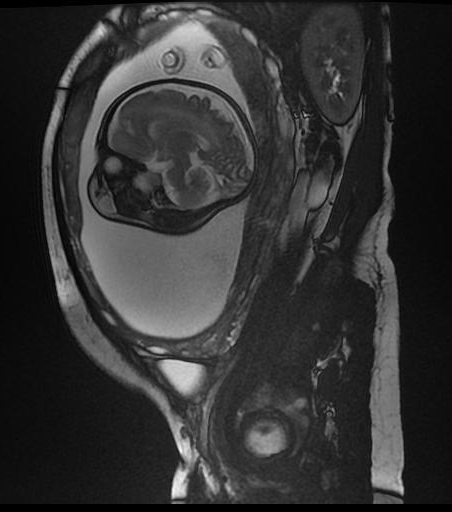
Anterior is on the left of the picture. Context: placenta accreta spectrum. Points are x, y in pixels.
Sagittal MRI of the gravid uterus, balanced turbo field echo.
{"maternal kidney": "(346, 33)", "placenta": "(244, 55)", "amniotic fluid": "(128, 72), (174, 273) and (192, 317)", "fetal brain": "(159, 149)", "iliopsoas muscle": "(280, 348)", "gluteal muscle": "(351, 397)"}